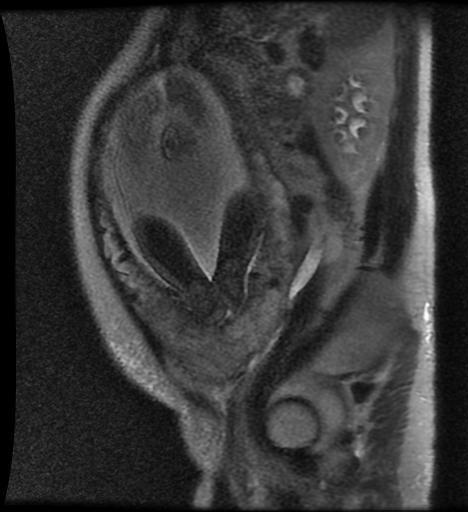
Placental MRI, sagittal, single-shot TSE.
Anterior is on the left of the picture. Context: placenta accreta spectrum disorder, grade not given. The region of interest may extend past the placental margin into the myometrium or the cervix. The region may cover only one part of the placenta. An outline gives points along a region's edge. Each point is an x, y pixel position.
Position of the placenta accreta region of interest: outline 292,228 283,263 282,308 270,335 250,354 237,378 212,381 191,377 162,344 136,302 131,282 137,272 196,320 220,322 243,307 262,255 281,231.
The region takes up about 4% of the picture's area. It spans about 30% of the picture's height.